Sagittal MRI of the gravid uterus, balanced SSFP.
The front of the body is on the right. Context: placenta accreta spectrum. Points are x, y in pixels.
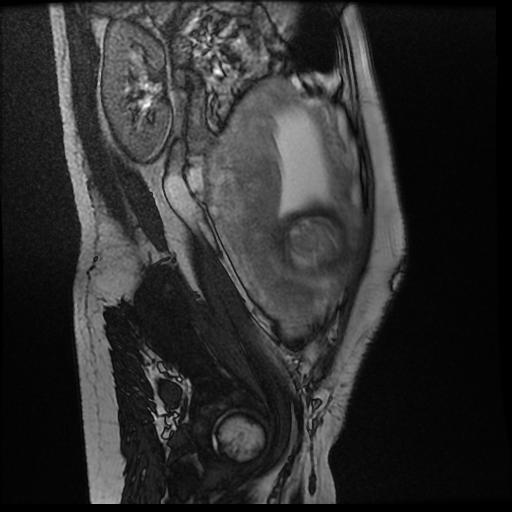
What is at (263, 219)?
Placenta.
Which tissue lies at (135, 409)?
Gluteal muscle.
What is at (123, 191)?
Iliopsoas muscle.
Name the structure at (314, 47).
Maternal bowel.